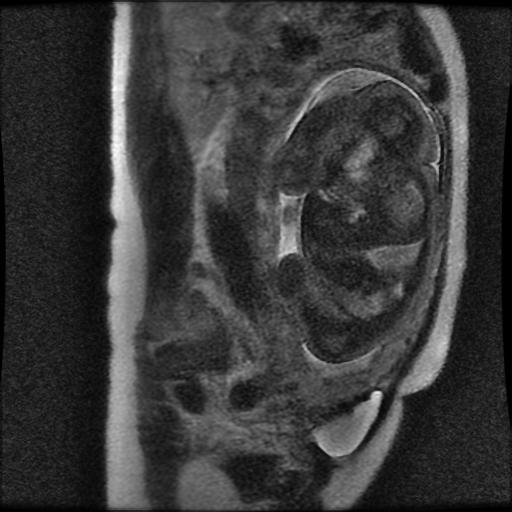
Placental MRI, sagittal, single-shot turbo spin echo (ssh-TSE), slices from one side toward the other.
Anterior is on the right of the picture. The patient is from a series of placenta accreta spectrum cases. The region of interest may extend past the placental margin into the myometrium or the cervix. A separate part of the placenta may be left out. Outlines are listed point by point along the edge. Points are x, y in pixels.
Image 1: placenta accreta region of interest, outline 272,188 257,208 253,239 263,317 292,404 310,416 321,416 335,406 367,398 398,367 429,298 436,258 385,346 354,374 322,377 307,362 298,330 281,307 271,282.
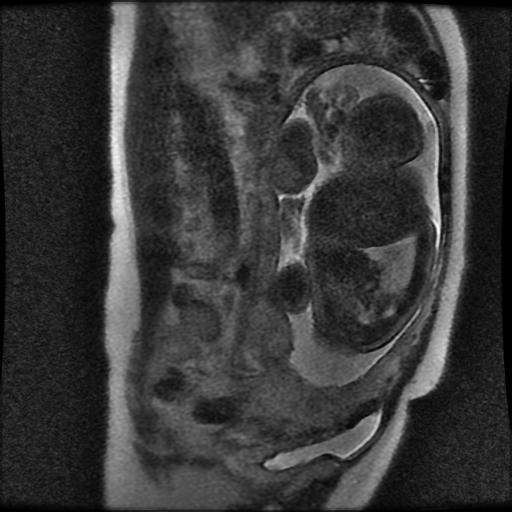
Image 2: region of interest, outline 262,183 253,199 253,259 226,376 240,403 235,435 264,450 354,425 375,411 439,285 377,364 353,383 311,391 288,359 284,319 272,293 274,195.
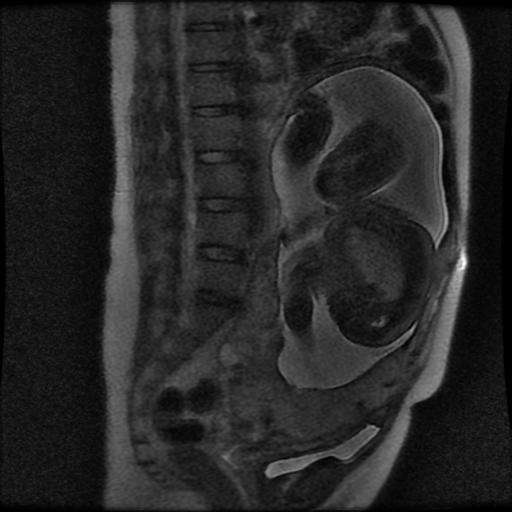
Image 3: region of interest, outline 443,235 437,275 416,330 390,356 324,391 287,383 277,370 277,254 271,236 264,242 217,366 224,406 215,439 230,464 244,467 276,451 344,440 403,391 449,265.
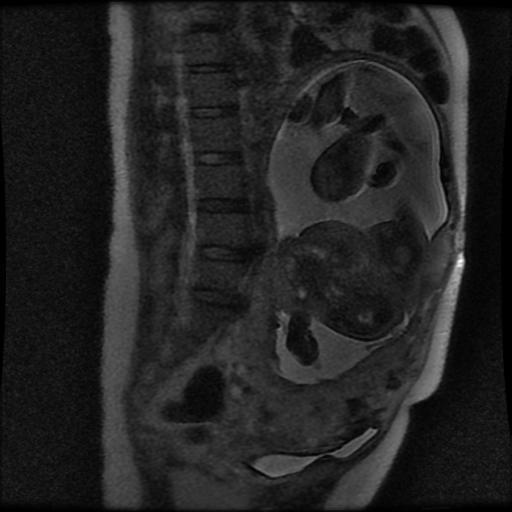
Image 4: region of interest, outline 264,187 252,235 248,312 225,343 226,408 211,433 211,452 224,460 326,452 374,425 418,368 450,244 450,213 431,243 412,313 395,337 327,382 289,383 272,366 274,240.
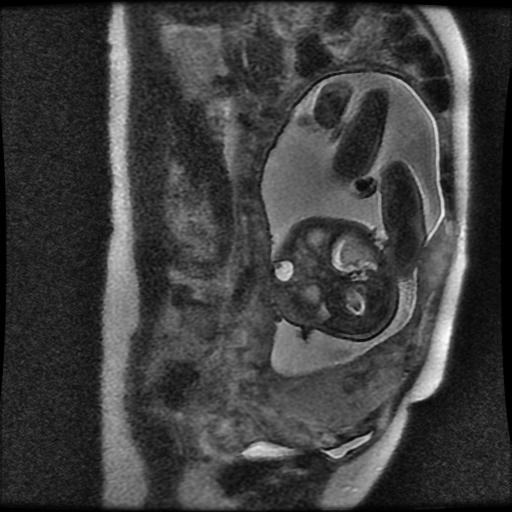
Image 5: region of interest, outline 258,193 248,195 239,267 221,302 219,378 208,437 223,447 253,438 325,447 359,437 408,369 417,320 448,265 453,220 447,217 425,253 415,317 403,329 357,356 287,378 269,367 275,323 268,223.
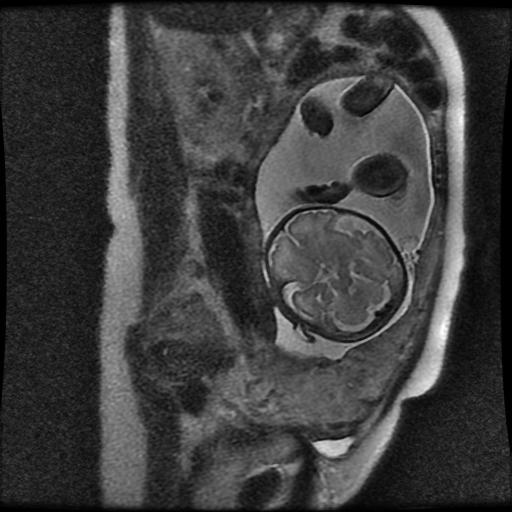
Image 6: region of interest, outline 247,204 244,228 255,340 242,407 258,428 343,437 368,415 384,381 415,336 432,271 432,234 405,322 333,359 283,355 270,345 275,334 271,301 259,278 258,225.
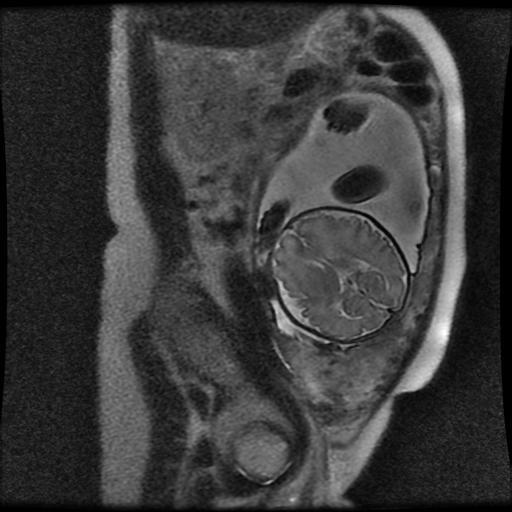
Image 7: region of interest, outline 434,242 423,253 403,319 386,333 328,354 294,334 284,338 276,323 287,363 317,413 342,421 375,398 389,380 404,356 414,326.
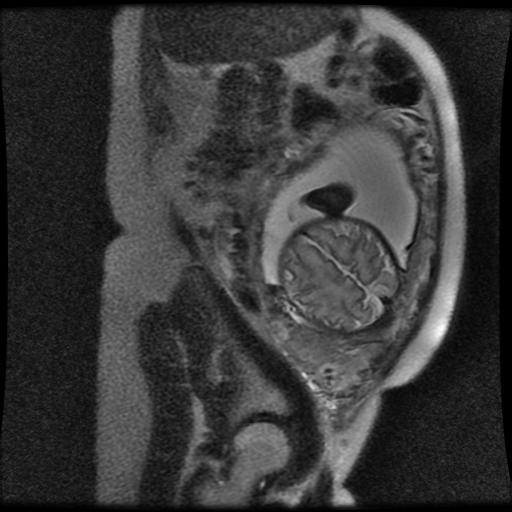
Image 8: region of interest, outline 419,245 391,315 366,334 332,335 287,315 278,314 274,319 296,360 318,386 340,393 348,386 360,386 382,366 417,282.